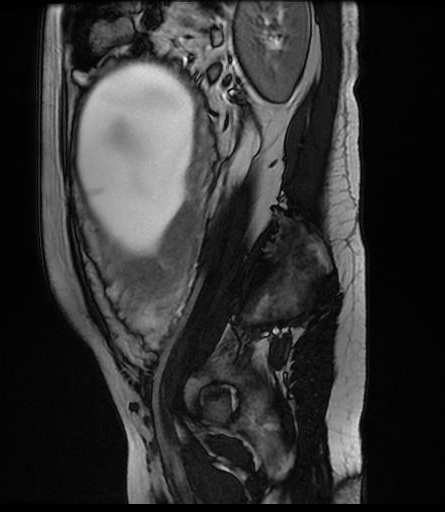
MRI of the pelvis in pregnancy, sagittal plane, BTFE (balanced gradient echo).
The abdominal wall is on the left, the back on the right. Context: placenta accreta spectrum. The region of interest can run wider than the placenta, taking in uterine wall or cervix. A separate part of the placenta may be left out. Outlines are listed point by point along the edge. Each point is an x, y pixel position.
From top to bottom the placenta accreta region of interest covers roughly 40% of the picture.
{"placenta accreta region of interest": "outline 205,133 207,184 194,277 177,317 157,347 126,324 109,299 86,240 82,202 116,249 125,254 157,255 161,237 189,189"}